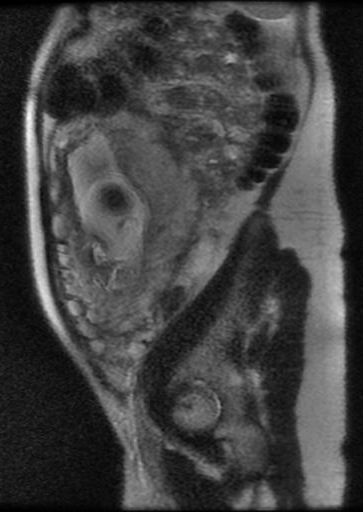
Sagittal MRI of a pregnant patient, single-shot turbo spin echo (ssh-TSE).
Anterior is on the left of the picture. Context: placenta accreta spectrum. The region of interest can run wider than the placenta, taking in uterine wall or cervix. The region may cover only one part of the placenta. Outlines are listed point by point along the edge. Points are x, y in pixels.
- The placental region of interest is at most about 30% as thick as it is long.
Placental region of interest: outline (116, 114) (134, 114) (164, 129) (198, 198) (195, 226) (175, 267) (155, 303) (139, 314) (148, 201) (106, 133).